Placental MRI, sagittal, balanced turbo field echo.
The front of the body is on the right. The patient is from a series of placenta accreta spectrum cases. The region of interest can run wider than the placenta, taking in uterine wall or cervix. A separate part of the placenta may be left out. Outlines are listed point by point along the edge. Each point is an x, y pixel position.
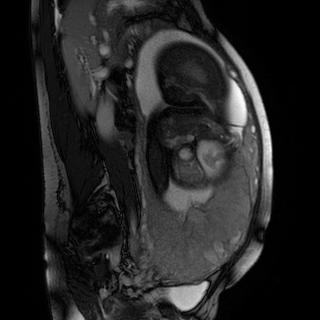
- The placental region of interest takes up about 9% of the picture's area.
- It spans about 40% of the picture's height.
Position of the placental region of interest: outline 241,148 232,178 215,187 204,208 190,208 181,226 151,192 136,155 139,245 159,282 197,283 217,271 242,244 254,201 254,174.